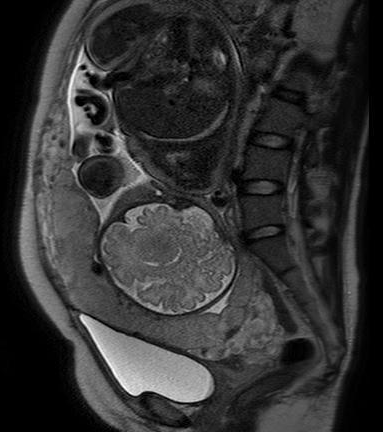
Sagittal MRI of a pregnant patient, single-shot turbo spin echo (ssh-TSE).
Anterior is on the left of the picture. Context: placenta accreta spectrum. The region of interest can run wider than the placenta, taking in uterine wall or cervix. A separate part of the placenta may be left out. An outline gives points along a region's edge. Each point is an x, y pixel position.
Placenta accreta region of interest: outline (60, 164) (74, 178) (97, 216) (92, 269) (131, 305) (157, 320) (211, 314) (221, 317) (237, 285) (240, 261) (236, 238) (254, 263) (284, 334) (282, 346) (263, 372) (242, 381) (225, 378) (196, 358) (84, 314) (65, 302) (44, 250) (34, 198) (40, 179).
The region takes up about 10% of the picture's area.